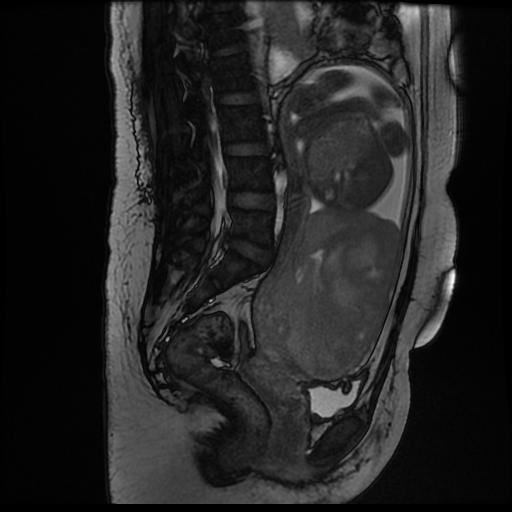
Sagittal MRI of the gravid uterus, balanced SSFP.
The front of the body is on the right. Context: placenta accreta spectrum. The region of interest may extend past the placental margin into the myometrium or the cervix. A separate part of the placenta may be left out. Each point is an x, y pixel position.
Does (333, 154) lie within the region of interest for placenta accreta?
No, it lies outside the region.
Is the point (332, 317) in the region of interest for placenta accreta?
Yes, it lies within the region.
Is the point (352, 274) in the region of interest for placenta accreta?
Yes, it lies within the region.